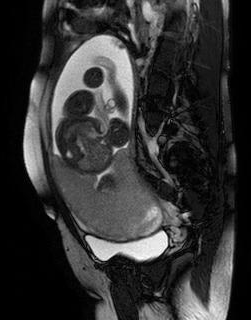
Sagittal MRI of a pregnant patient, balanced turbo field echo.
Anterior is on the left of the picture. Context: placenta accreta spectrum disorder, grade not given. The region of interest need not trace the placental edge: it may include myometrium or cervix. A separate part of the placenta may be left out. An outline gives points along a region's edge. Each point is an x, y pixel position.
The placental region of interest fills about 8% of the picture. It spans about 30% of the picture's height.
{"placental region of interest": "outline 134,148 143,176 158,197 162,214 158,227 147,236 124,241 93,236 79,227 64,200 53,174 51,155 70,171 95,176 98,191 109,191 116,182 116,154"}